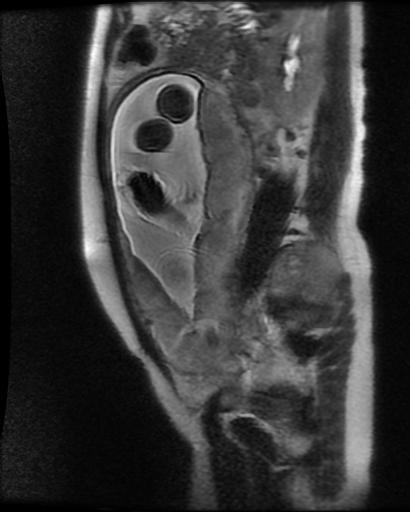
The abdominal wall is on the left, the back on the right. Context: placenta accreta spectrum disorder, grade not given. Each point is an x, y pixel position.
MRI of the pelvis in pregnancy, sagittal plane, single-shot turbo spin echo (ssh-TSE).
Position of the maternal kidney: (310, 53).
Position of the placenta: (216, 133).
Position of the fetal limb: (154, 136).
Position of the paraspinal muscle: (330, 151).
Position of the iliopsoas muscle: (277, 198) and (265, 249).
Position of the myometrium: (185, 360).
Position of the gluteal muscle: (317, 421).